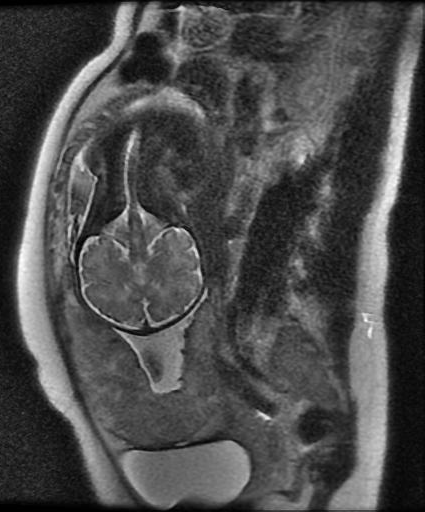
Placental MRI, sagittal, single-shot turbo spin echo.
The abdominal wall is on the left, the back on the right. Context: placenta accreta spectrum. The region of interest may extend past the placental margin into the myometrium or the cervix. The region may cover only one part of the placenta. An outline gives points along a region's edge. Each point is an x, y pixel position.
Placenta accreta region of interest: outline 66,268 73,295 128,344 149,389 164,395 180,390 189,329 212,302 217,366 248,409 249,428 161,446 130,444 106,429 71,371 57,327 56,279.
- The region takes up about 7% of the picture's area.